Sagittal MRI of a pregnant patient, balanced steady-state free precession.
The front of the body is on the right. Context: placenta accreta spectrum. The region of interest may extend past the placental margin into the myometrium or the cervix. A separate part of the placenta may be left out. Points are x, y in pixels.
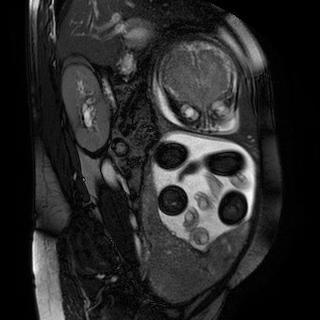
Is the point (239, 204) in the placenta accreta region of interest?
No, it is outside.
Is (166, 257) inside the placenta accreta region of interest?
Yes, it is inside.
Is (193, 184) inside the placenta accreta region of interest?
No.